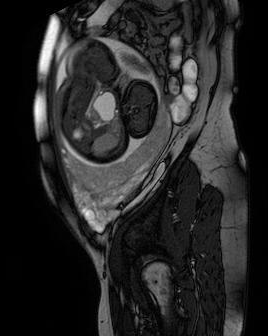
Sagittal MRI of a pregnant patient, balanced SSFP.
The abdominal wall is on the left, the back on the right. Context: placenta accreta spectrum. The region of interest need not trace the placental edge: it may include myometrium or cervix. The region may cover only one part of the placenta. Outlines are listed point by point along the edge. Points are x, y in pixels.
Position of the placental region of interest: outline (162, 96) (171, 120) (169, 140) (132, 200) (118, 209) (119, 213) (102, 231) (97, 231) (84, 218) (71, 194) (59, 156) (60, 142) (81, 164) (90, 167) (112, 167) (125, 162) (143, 146) (149, 136).
At its thickest the region measures about 35% of its long extent. It spans about 40% of the picture's height.